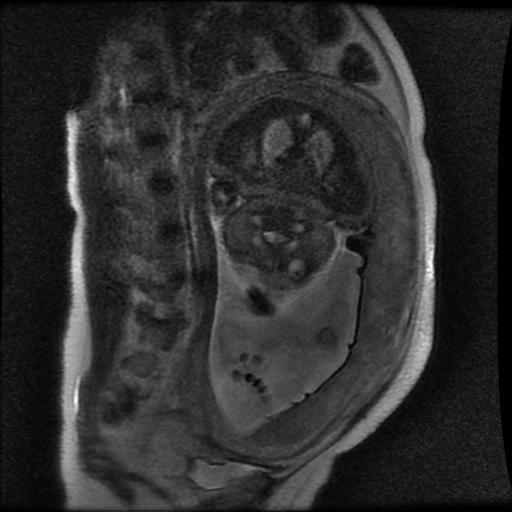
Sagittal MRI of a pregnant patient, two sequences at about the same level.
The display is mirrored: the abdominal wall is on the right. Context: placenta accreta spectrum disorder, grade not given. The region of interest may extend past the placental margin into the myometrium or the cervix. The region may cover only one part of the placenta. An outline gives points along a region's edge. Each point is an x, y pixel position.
Image 1, single-shot TSE: placenta accreta region of interest, outline 361,104 380,196 354,347 332,379 234,450 259,456 299,450 364,396 399,350 418,268 416,210 405,166.
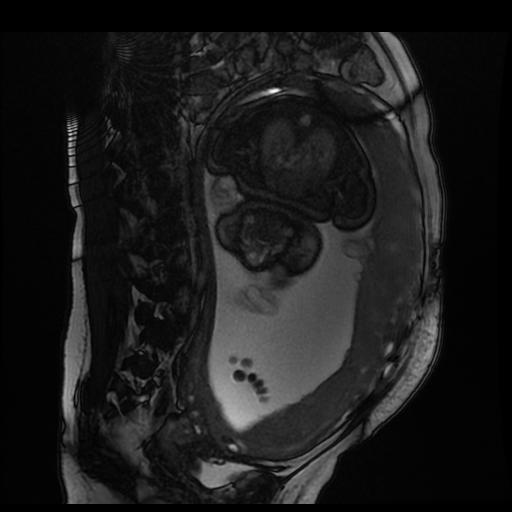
Image 2, balanced turbo field echo: region of interest, outline 392,124 360,132 382,191 352,349 303,401 240,431 242,442 264,457 281,461 302,454 330,434 388,374 410,326 423,228 407,134.